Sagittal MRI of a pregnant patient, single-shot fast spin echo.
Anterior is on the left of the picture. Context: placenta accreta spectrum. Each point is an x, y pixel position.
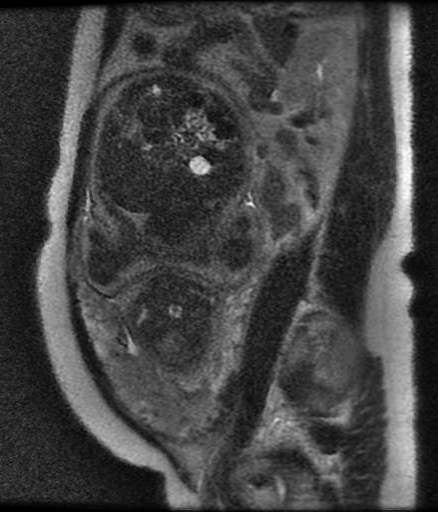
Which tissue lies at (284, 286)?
Iliopsoas muscle.
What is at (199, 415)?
Placenta.
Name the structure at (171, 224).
Fetal trunk.
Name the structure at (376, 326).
Subcutaneous fat.